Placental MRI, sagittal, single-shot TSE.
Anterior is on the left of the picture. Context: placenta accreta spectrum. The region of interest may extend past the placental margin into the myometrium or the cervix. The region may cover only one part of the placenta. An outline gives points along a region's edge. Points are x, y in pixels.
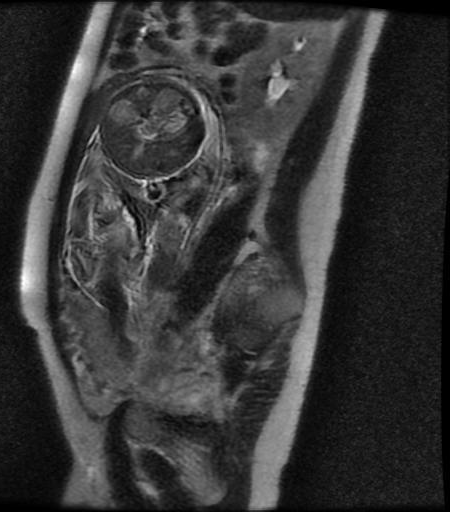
- The region of interest for placenta accreta fills about 2% of the picture.
Region of interest for placenta accreta: outline 64,276 105,313 116,350 152,378 149,384 123,397 102,393 70,367 58,330.